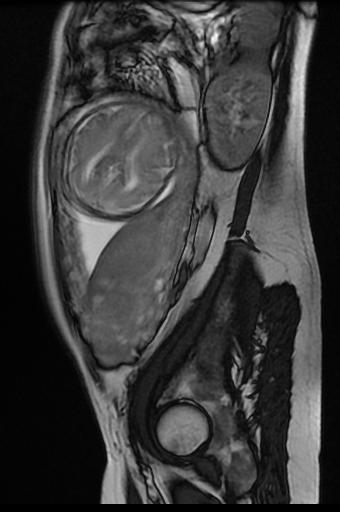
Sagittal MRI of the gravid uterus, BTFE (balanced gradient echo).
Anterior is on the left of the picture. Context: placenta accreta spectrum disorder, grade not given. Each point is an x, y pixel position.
Maternal bowel: (105, 29).
Maternal kidney: (229, 90).
Fetal brain: (83, 141).
Amniotic fluid: (92, 232).
Placenta: (135, 263).
Gluteal muscle: (278, 306) and (272, 387).
Myometrium: (120, 355).
Iliopsoas muscle: (152, 380).